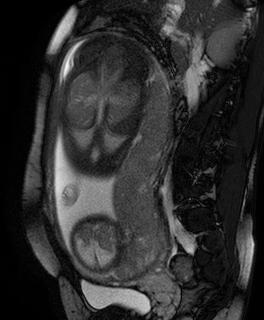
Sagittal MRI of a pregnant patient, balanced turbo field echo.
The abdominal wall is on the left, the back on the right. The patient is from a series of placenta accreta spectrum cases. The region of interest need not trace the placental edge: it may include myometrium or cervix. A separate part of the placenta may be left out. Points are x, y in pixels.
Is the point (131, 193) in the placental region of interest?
Yes, it lies within the region.
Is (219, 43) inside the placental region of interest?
No.
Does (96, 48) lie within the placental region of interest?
No.